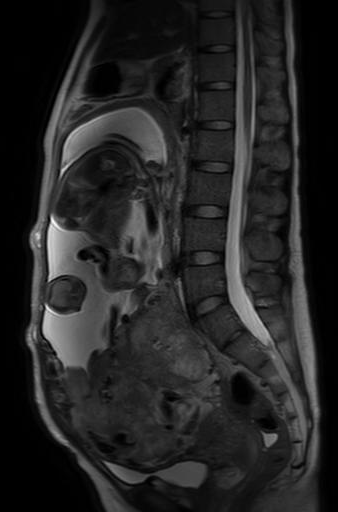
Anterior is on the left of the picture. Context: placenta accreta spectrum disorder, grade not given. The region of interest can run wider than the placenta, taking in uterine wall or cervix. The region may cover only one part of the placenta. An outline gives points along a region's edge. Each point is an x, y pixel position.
MRI of the pelvis in pregnancy, sagittal plane, single-shot turbo spin echo.
Measurements: The placental region of interest spans about 35% of the picture's height.
Placental region of interest: outline 174,284 187,321 221,369 232,416 256,431 258,444 239,468 214,469 186,459 144,473 91,454 57,418 47,385 52,377 78,369 88,378 94,351 106,349 122,324 163,286.